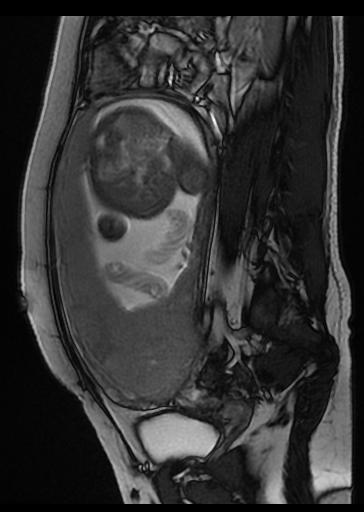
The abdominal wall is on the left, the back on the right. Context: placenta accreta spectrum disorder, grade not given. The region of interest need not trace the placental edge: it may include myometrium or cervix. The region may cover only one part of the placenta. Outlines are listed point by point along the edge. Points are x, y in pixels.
Sagittal MRI of a pregnant patient, balanced steady-state free precession.
Region of interest for placenta accreta: outline (90, 106) (80, 159) (84, 201) (96, 267) (112, 293) (132, 308) (166, 300) (198, 250) (199, 351) (182, 390) (164, 406) (112, 402) (85, 366) (60, 309) (52, 258) (54, 182) (71, 130).
- The region fills about 10% of the picture.